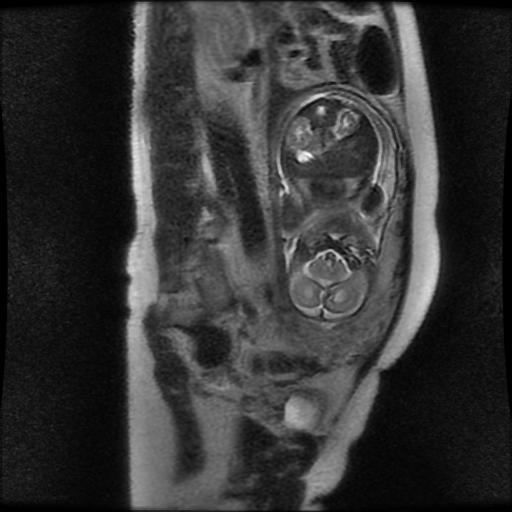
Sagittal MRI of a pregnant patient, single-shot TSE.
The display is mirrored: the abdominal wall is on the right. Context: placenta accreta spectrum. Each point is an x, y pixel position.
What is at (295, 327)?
Placenta.
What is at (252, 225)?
Iliopsoas muscle.
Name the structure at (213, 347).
Rectum or sigmoid colon.
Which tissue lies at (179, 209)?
Paraspinal muscle.
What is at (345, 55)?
Maternal bowel.